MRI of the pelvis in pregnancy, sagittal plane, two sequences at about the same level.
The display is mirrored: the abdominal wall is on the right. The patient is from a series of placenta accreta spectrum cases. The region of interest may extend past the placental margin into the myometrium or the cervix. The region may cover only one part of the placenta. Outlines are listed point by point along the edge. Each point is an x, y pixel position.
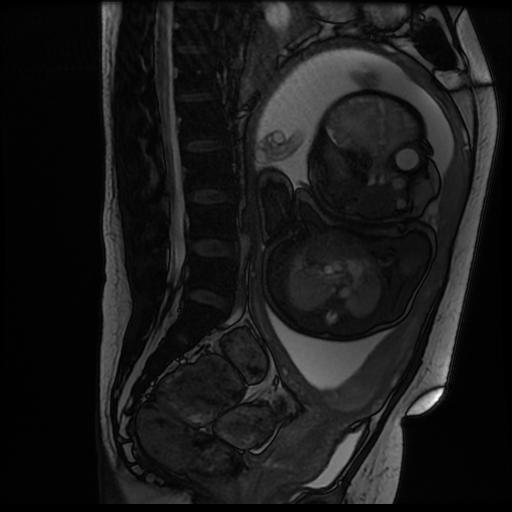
Image 1, balanced turbo field echo: region of interest for placenta accreta, outline 401,54 403,67 439,100 456,141 456,153 442,202 440,246 434,270 422,286 409,318 375,350 345,386 334,390 311,390 298,385 303,400 299,412 285,423 262,454 265,461 277,470 315,472 323,466 349,427 383,406 404,372 420,325 443,280 468,187 470,152 460,118 446,92 414,59.
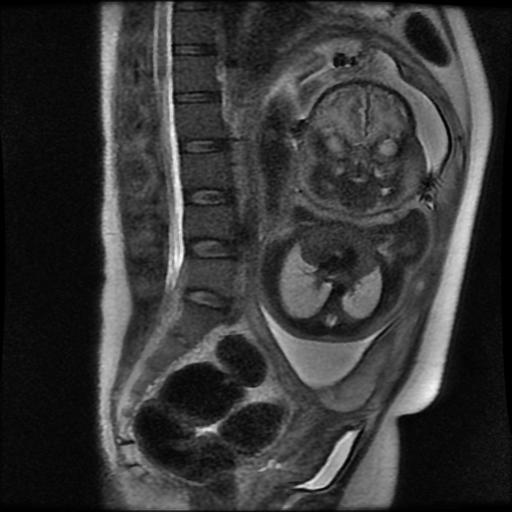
Image 2, single-shot turbo spin echo (ssh-TSE): region of interest, outline 396,44 409,81 430,97 448,128 448,158 437,200 437,245 433,261 420,279 404,313 358,367 344,379 298,398 296,413 266,463 282,473 305,477 316,472 344,432 363,423 384,400 411,353 442,266 462,180 462,131 442,89 407,50.